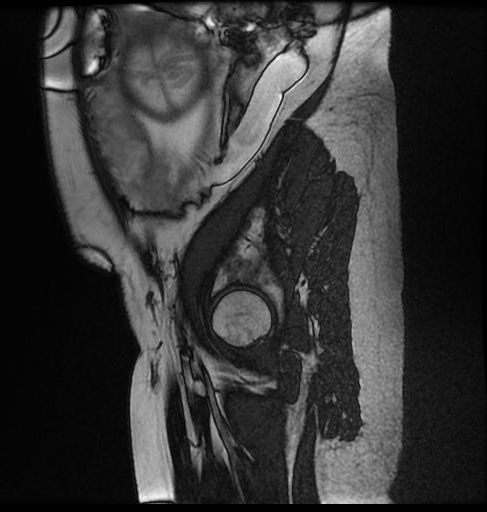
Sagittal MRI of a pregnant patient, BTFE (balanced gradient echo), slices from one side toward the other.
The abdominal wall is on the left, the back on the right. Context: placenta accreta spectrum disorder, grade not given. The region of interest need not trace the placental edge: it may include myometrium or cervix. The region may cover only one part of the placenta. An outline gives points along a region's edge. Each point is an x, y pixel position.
Image 1: placenta accreta region of interest, outline (110, 73) (119, 73) (118, 97) (135, 114) (147, 150) (160, 152) (173, 181) (181, 165) (190, 172) (188, 194) (176, 213) (130, 207) (111, 172) (86, 109) (89, 91).
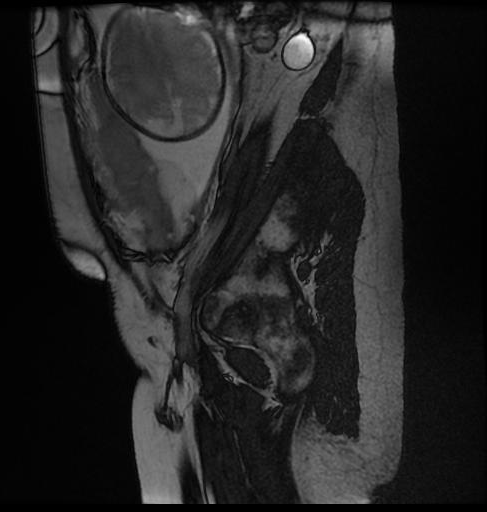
Image 2: region of interest, outline (96, 67) (113, 109) (160, 165) (172, 233) (157, 253) (135, 249) (111, 218) (113, 201) (81, 138) (76, 103).
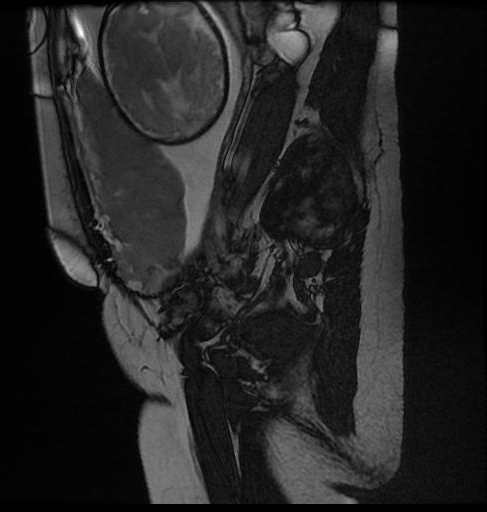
Image 3: region of interest, outline (82, 66) (112, 107) (181, 174) (187, 230) (178, 276) (164, 291) (127, 288) (112, 245) (99, 230) (70, 112).
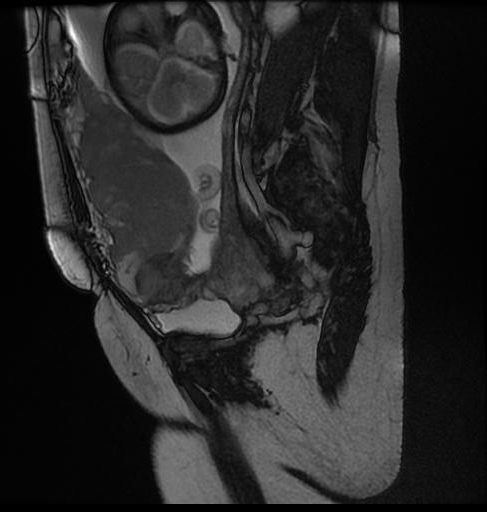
Image 4: region of interest, outline (77, 66) (89, 74) (126, 120) (184, 171) (195, 191) (193, 231) (184, 257) (193, 270) (212, 265) (222, 206) (226, 116) (231, 101) (236, 104) (231, 144) (235, 197) (244, 226) (268, 256) (273, 282) (269, 294) (245, 314) (233, 313) (219, 298) (205, 301) (201, 297) (185, 307) (151, 312) (113, 277) (97, 246) (64, 125).
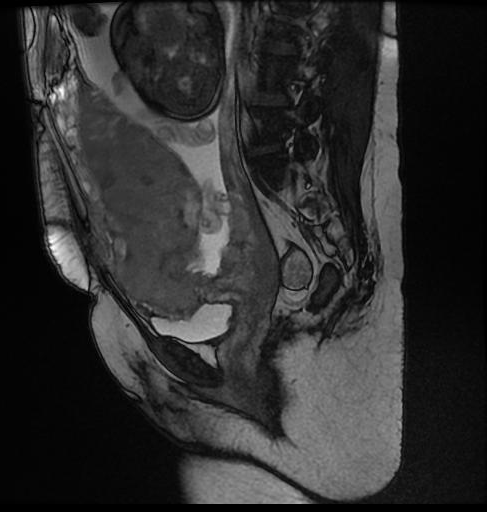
Image 5: region of interest, outline (79, 73) (189, 168) (199, 191) (199, 241) (188, 268) (212, 275) (230, 234) (221, 152) (233, 102) (238, 154) (277, 252) (279, 282) (270, 314) (248, 316) (235, 305) (207, 302) (188, 321) (147, 321) (130, 305) (93, 248) (88, 214) (61, 143).
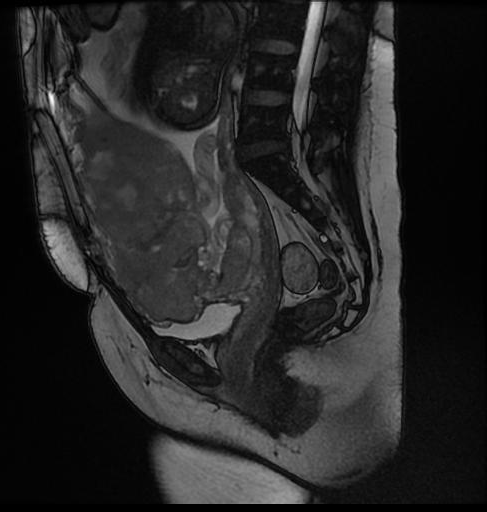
Image 6: region of interest, outline (86, 106) (172, 144) (208, 240) (215, 223) (232, 210) (222, 196) (217, 135) (222, 111) (230, 112) (233, 158) (261, 193) (275, 229) (275, 301) (264, 310) (210, 301) (194, 320) (162, 327) (140, 316) (98, 250) (58, 138).
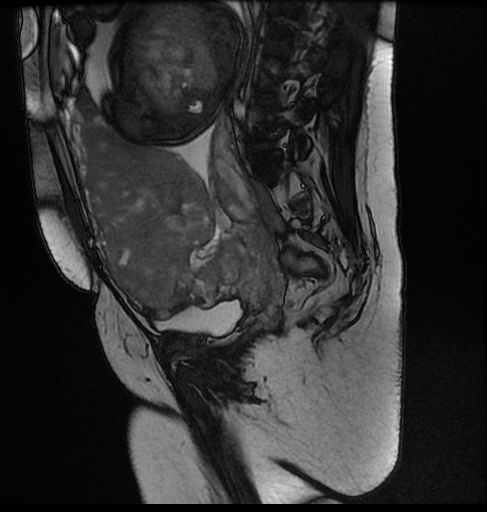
Image 7: region of interest, outline (81, 84) (128, 144) (175, 153) (203, 180) (209, 240) (215, 234) (210, 140) (216, 120) (228, 112) (237, 155) (283, 270) (282, 307) (253, 315) (231, 298) (207, 309) (188, 307) (164, 321) (138, 312) (92, 242) (62, 116).
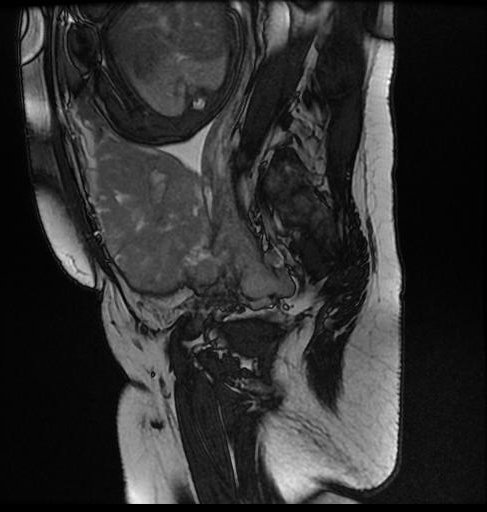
Image 8: region of interest, outline (91, 93) (115, 133) (198, 175) (211, 130) (239, 104) (236, 192) (267, 263) (292, 273) (286, 293) (269, 306) (224, 306) (203, 301) (184, 284) (160, 298) (129, 290) (89, 209) (67, 131) (65, 108).
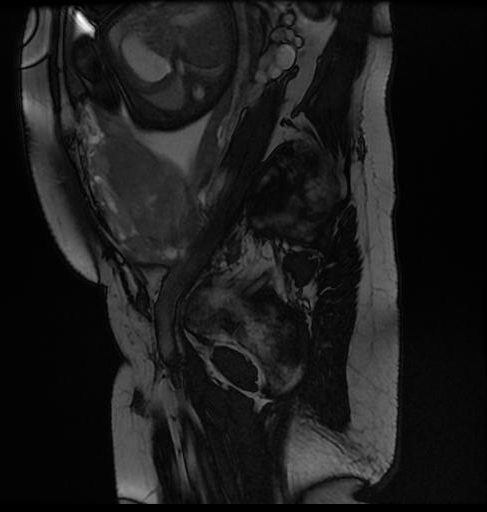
Image 9: region of interest, outline (235, 81) (242, 101) (206, 186) (192, 241) (182, 255) (165, 264) (134, 264) (105, 231) (93, 200) (79, 145) (76, 102) (84, 98) (98, 113) (115, 118) (142, 148) (154, 155) (166, 154) (184, 174) (192, 166) (215, 106).
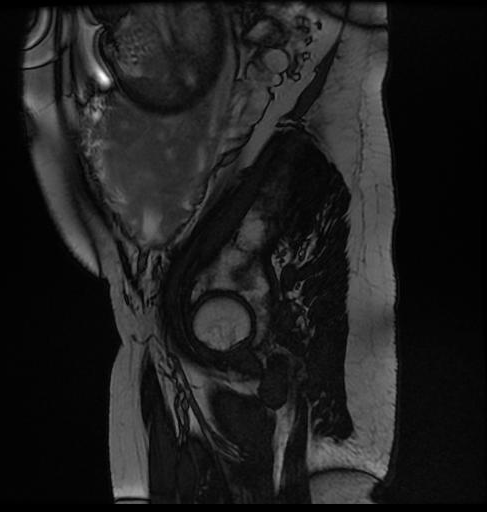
Image 10: region of interest, outline (233, 74) (217, 151) (194, 209) (166, 241) (137, 241) (92, 168) (82, 123) (89, 107) (113, 92) (154, 122) (173, 123).